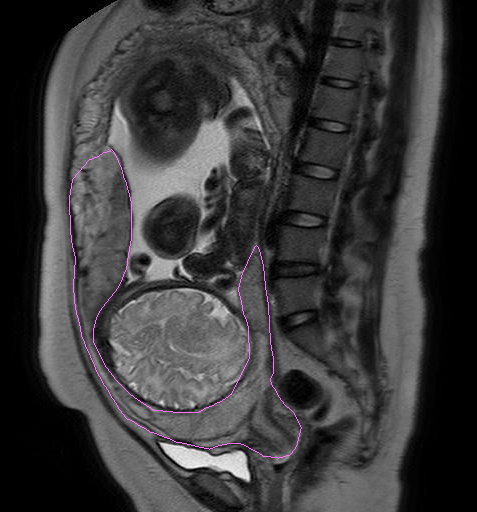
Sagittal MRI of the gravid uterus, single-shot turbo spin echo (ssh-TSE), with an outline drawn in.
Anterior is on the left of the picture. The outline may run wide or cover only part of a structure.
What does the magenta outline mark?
The placental region of interest. It spans about 60% of the picture's height.